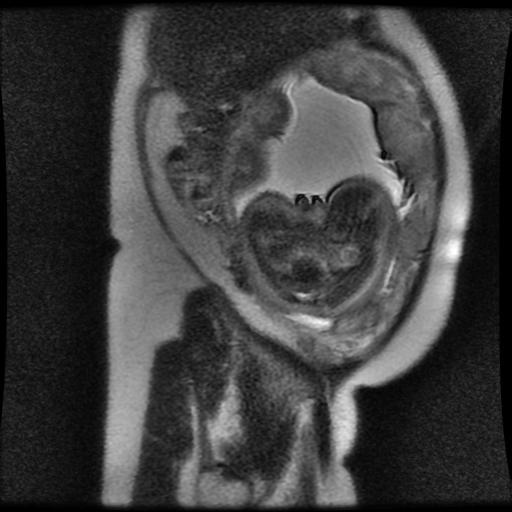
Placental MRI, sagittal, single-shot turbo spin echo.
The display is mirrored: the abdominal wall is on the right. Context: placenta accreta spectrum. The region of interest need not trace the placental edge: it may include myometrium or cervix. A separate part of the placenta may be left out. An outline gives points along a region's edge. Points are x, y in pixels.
Position of the placental region of interest: outline (380, 41) (343, 42) (304, 62) (330, 89) (375, 110) (381, 150) (411, 198) (412, 223) (387, 295) (346, 315) (336, 326) (343, 332) (380, 322) (403, 302) (429, 247) (439, 181) (427, 100) (408, 62).
The region spans about 55% of the picture's height.